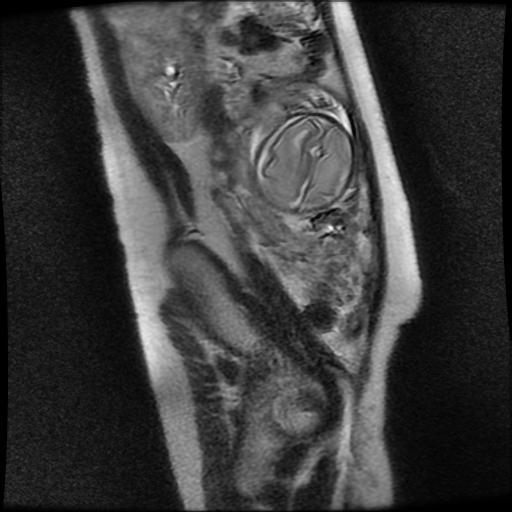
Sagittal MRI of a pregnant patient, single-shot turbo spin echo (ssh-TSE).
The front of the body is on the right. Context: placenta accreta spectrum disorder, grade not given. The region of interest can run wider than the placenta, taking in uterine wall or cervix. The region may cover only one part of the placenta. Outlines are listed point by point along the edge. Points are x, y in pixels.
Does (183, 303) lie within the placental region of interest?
No, it is outside.
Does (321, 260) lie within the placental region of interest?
Yes, it lies within the region.
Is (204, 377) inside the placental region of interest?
No, it lies outside the region.
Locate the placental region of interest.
Placental region of interest: outline 364,181 354,213 337,234 308,233 259,203 243,201 293,275 317,292 345,299 361,283 373,246.